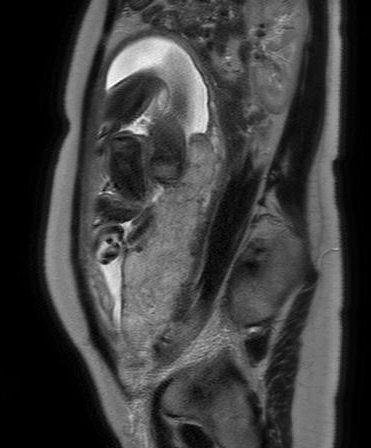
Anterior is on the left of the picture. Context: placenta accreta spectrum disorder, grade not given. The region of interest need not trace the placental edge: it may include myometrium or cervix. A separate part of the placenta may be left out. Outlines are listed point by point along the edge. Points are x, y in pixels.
Sagittal MRI of a pregnant patient, single-shot turbo spin echo (ssh-TSE).
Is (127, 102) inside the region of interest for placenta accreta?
No, it lies outside the region.
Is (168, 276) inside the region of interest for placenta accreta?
Yes.
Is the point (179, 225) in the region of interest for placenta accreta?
Yes, it lies within the region.
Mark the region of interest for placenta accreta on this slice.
Region of interest for placenta accreta: outline 221,129 225,167 182,317 159,354 137,360 123,335 126,249 143,242 159,202 185,180 191,142.